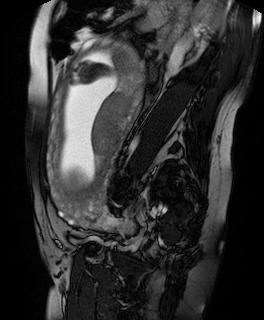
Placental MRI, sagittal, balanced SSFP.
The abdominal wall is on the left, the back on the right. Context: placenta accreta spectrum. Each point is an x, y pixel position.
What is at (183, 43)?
Maternal kidney.
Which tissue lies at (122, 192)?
Maternal bowel.
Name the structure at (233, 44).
Paraspinal muscle.
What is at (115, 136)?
Placenta.
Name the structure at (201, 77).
Iliopsoas muscle.